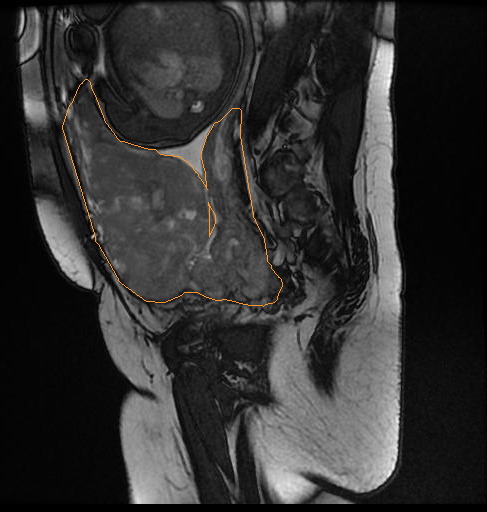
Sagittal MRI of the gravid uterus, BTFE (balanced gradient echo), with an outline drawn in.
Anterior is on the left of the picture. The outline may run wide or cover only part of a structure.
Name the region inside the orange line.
The placental region of interest. From top to bottom the region covers roughly 45% of the picture.